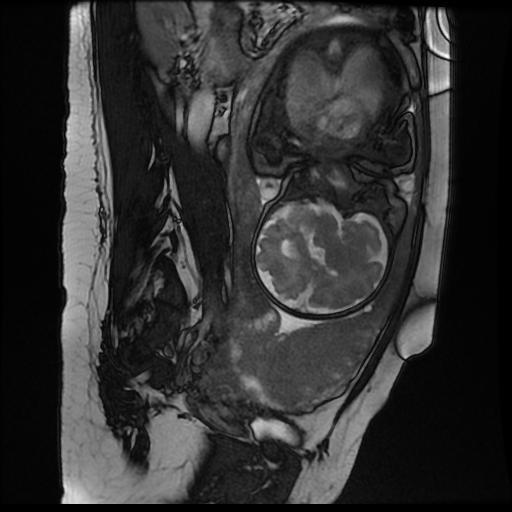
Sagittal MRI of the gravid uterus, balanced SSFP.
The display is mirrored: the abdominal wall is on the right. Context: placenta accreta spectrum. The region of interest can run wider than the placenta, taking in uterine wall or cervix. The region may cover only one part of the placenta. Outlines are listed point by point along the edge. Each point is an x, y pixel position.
- The placental region of interest fills about 7% of the picture.
Placental region of interest: outline 241,137 230,168 233,290 226,341 207,367 205,389 212,401 311,411 345,392 381,333 407,279 413,205 394,273 371,308 348,320 277,335 278,317 253,286 245,254 260,204.